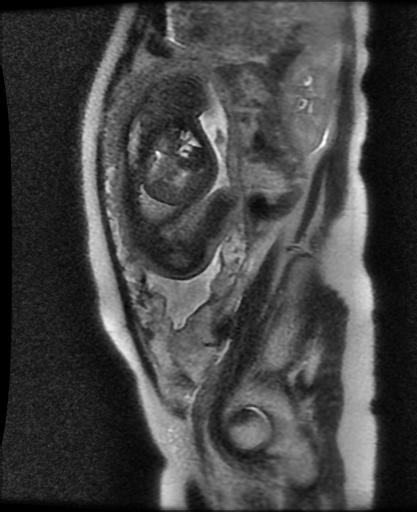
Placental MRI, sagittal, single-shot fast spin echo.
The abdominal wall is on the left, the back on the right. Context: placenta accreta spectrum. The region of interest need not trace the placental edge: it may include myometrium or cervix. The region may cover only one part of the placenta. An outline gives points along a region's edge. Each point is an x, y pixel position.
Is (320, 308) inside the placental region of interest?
No.
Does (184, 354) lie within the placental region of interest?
Yes, it lies within the region.
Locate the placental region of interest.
Placental region of interest: outline (233, 249) (239, 251) (240, 264) (215, 315) (218, 349) (196, 393) (184, 401) (167, 394) (153, 365) (139, 323) (140, 272) (143, 285) (160, 295) (160, 313) (170, 317) (177, 330) (206, 303) (212, 282) (223, 270) (224, 251).